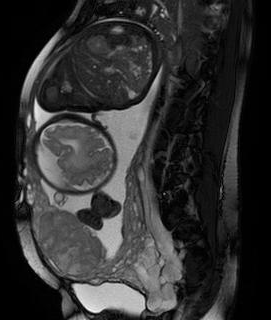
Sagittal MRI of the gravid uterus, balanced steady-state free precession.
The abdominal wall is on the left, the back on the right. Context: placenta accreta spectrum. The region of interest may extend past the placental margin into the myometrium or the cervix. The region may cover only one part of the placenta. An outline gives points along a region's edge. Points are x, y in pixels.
Position of the region of interest for placenta accreta: outline 52,210 77,219 103,250 100,267 86,279 58,275 42,255 36,225 42,212.
At its thickest the region measures about 65% of its long extent.